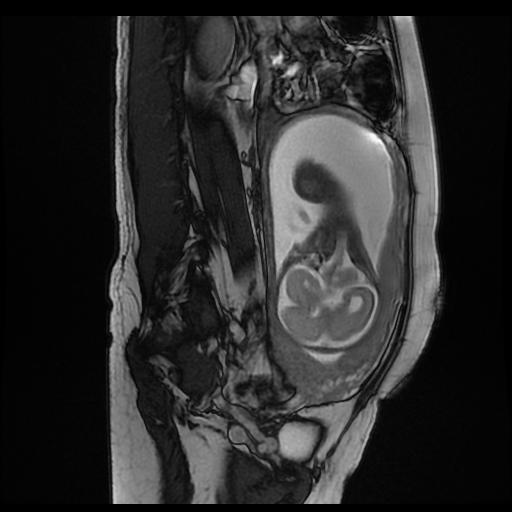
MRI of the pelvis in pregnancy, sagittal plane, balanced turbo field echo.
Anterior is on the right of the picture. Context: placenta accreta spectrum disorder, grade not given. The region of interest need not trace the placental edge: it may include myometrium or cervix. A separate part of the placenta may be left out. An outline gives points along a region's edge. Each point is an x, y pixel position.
The placental region of interest spans about 35% of the picture's height.
Position of the placental region of interest: outline (391, 234) (380, 255) (379, 317) (362, 343) (353, 352) (340, 356) (336, 363) (322, 363) (301, 350) (279, 328) (270, 304) (268, 329) (273, 358) (303, 398) (312, 402) (343, 399) (365, 383) (384, 357) (397, 325) (401, 303) (401, 268).